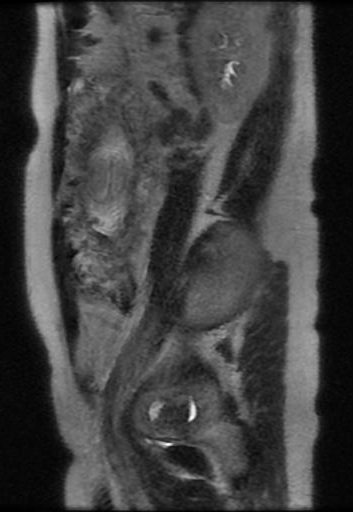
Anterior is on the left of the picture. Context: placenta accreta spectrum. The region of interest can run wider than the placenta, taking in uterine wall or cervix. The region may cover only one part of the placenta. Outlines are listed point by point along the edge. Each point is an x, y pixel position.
MRI of the pelvis in pregnancy, sagittal plane, single-shot turbo spin echo.
Measurements: The placental region of interest fills about 6% of the picture.
Position of the placental region of interest: outline 91,96 105,114 85,176 85,200 91,227 113,241 127,219 135,178 125,103 151,137 153,212 135,265 134,291 126,306 91,295 75,280 74,259 62,223 65,135 78,98.